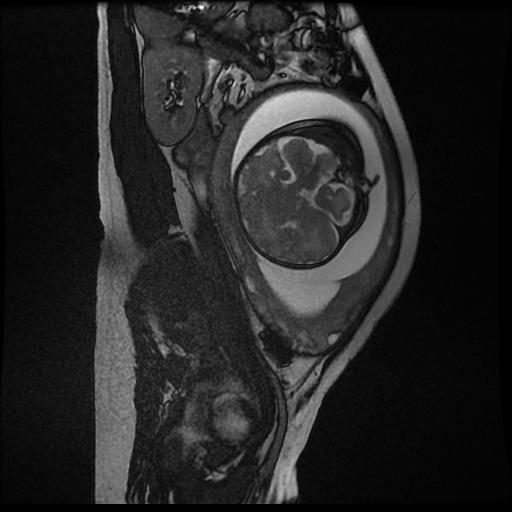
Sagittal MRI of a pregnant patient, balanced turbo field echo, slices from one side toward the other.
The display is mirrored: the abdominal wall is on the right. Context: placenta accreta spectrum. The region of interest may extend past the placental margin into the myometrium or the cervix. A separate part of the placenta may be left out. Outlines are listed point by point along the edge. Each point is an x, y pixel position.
Image 1: placental region of interest, outline 252,268 240,274 251,303 263,321 300,350 318,353 339,341 353,325 368,302 374,283 369,269 359,269 365,270 345,281 333,301 317,316 295,316.
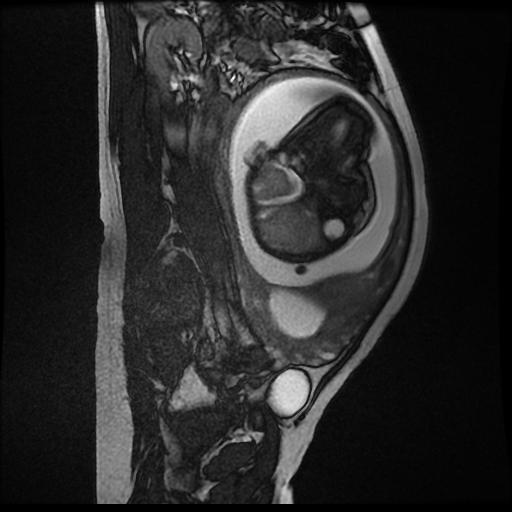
Image 2: region of interest, outline 229,233 241,313 248,328 273,359 275,369 288,363 315,366 339,356 375,313 387,290 381,280 371,274 337,275 311,287 292,289 310,297 329,313 315,336 294,340 277,332 268,310 270,286 248,266 239,245.
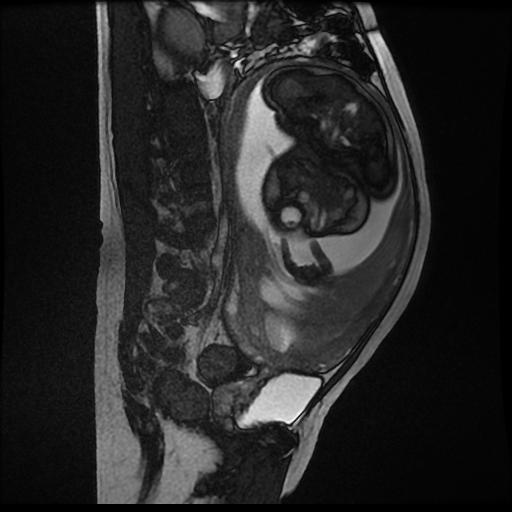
Image 3: region of interest, outline 255,81 240,82 227,98 218,141 234,264 225,320 244,354 261,367 319,373 329,370 352,348 397,285 411,254 416,207 411,179 405,172 405,194 376,252 340,275 327,277 317,294 293,314 293,346 278,351 266,341 258,287 266,246 238,209 234,185 245,95.
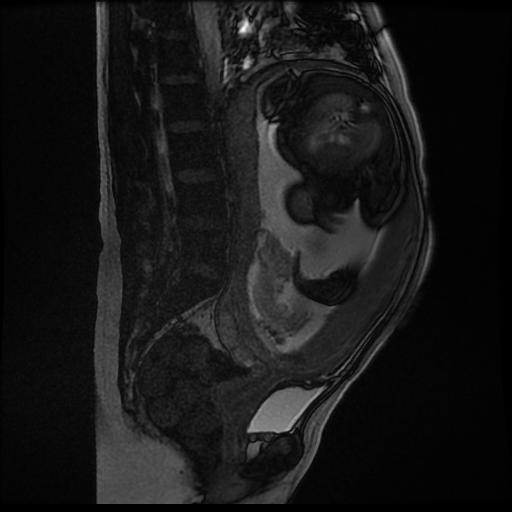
Image 4: region of interest, outline 249,83 234,93 226,110 223,143 229,189 229,262 227,280 216,312 218,332 228,352 236,362 249,369 216,389 219,402 237,405 256,398 276,384 306,383 323,378 351,353 395,290 416,239 418,220 410,185 402,210 379,244 352,296 331,313 299,352 276,354 264,345 248,316 247,307 246,279 259,205 256,130.
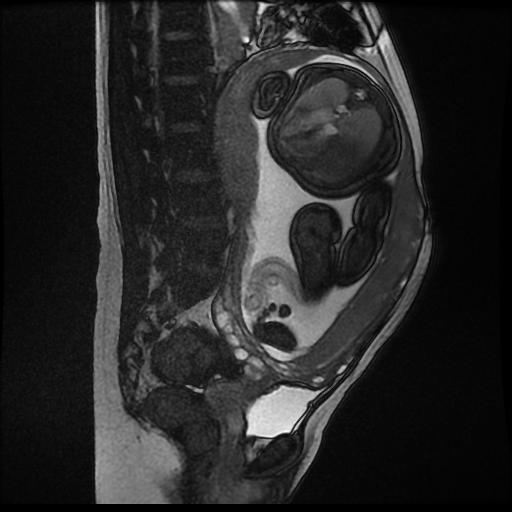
Image 5: region of interest, outline 317,45 278,46 251,56 228,80 216,108 219,181 236,225 212,303 242,373 237,382 212,386 207,402 229,412 279,382 322,386 349,365 399,296 422,237 423,205 407,140 386,244 346,309 288,362 260,347 246,328 240,308 243,230 258,183 252,87 267,71 319,54.
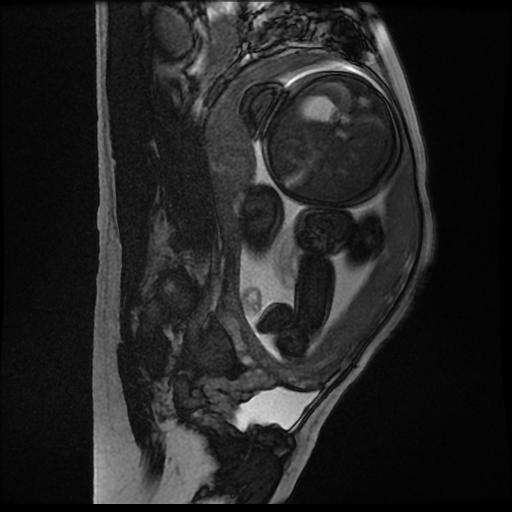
Image 6: region of interest, outline 312,50 281,52 251,64 213,103 206,125 209,173 224,235 222,291 216,313 248,368 251,383 265,388 276,383 311,388 346,366 405,285 417,239 413,168 406,163 387,200 385,256 310,357 301,363 281,364 245,323 237,297 240,224 232,198 252,175 254,155 236,112 236,101 255,80 324,55.
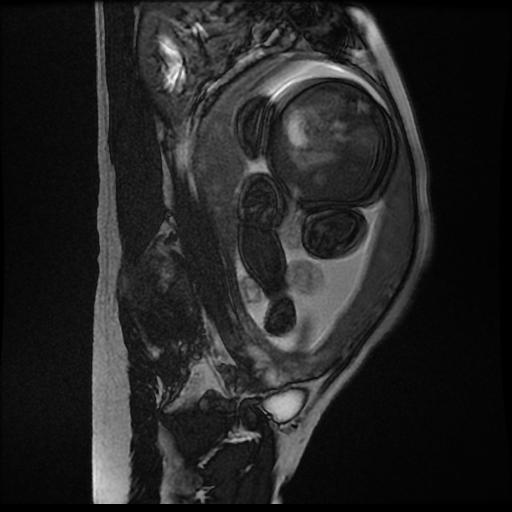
Image 7: region of interest, outline 294,58 264,59 226,89 207,113 195,147 198,181 241,324 243,342 261,384 277,388 324,373 358,340 400,280 412,248 412,174 406,147 369,273 330,339 317,354 298,356 281,351 263,336 243,306 234,266 237,239 235,204 241,174 231,125 241,103 255,88 271,72.
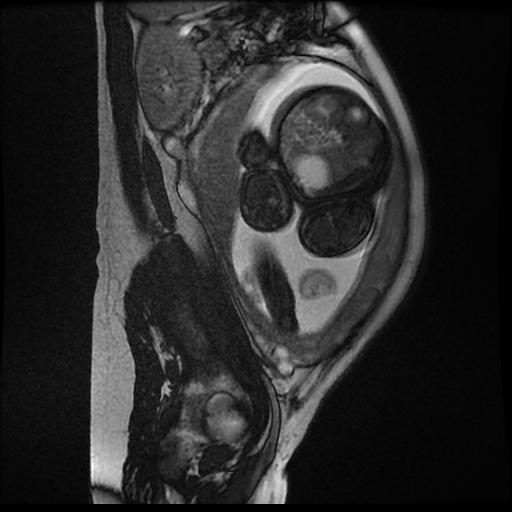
Image 8: region of interest, outline 263,67 239,75 212,102 192,136 190,150 197,205 207,237 260,349 272,368 284,373 303,364 319,363 334,353 381,293 399,257 402,162 393,142 395,166 381,233 345,299 312,335 284,338 262,317 239,282 231,242 237,179 237,159 231,146 252,96 264,81.
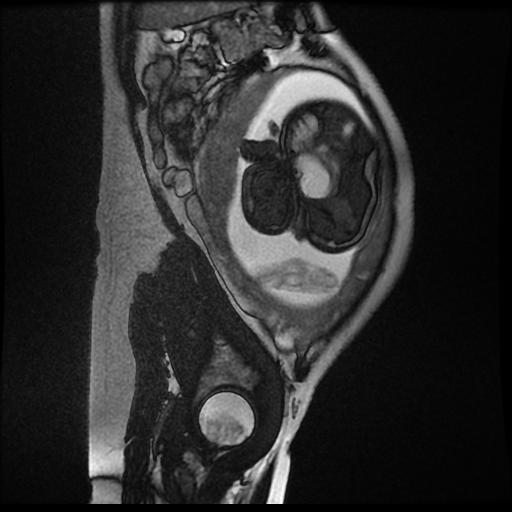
Image 9: region of interest, outline 274,71 243,85 202,144 195,158 196,196 186,199 186,213 236,301 244,310 264,321 273,332 281,352 294,347 300,353 335,328 377,265 388,230 390,182 384,156 376,224 354,263 346,286 315,310 287,310 271,302 232,256 225,236 225,220 245,132 262,98 283,73.
The region is largest on image 5.